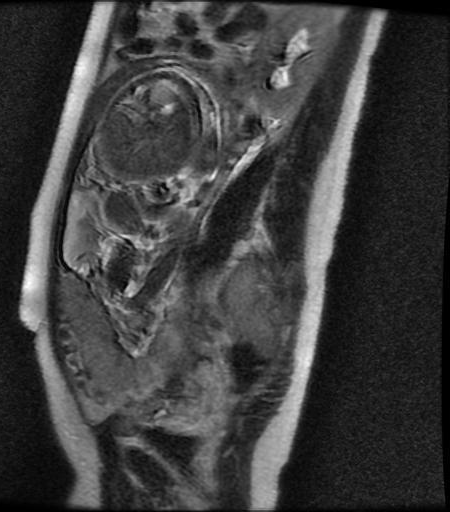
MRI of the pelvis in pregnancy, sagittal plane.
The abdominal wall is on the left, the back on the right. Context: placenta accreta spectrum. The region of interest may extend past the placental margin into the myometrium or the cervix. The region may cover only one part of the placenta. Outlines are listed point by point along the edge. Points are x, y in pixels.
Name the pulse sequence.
Single-shot turbo spin echo.
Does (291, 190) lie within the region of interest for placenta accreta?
No, it lies outside the region.
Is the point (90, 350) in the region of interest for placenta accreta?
Yes, it is inside.
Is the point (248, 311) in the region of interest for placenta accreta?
No, it lies outside the region.
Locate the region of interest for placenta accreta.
Region of interest for placenta accreta: outline 190,248 207,319 207,350 159,401 139,407 94,404 80,392 63,361 54,319 58,265 93,295 122,349 144,354 155,343 182,258.